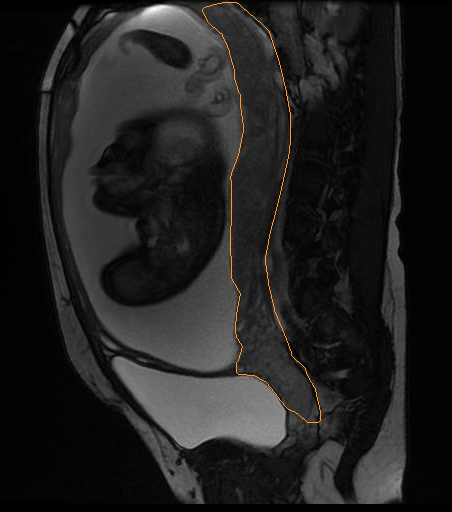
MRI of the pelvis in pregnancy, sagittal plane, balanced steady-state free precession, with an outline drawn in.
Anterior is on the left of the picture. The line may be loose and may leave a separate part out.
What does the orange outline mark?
The placenta accreta region of interest. It takes up about 7% of the picture's area.